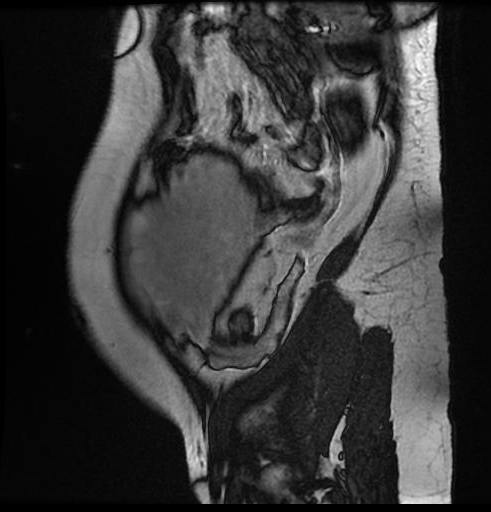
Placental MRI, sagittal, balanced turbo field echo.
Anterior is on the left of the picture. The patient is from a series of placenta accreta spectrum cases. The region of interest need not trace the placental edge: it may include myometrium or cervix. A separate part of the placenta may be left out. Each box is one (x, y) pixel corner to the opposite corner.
Placental region of interest: box (127, 159) to (259, 337).
At its thickest the region measures about 65% of its long extent. From top to bottom the region covers roughly 35% of the picture.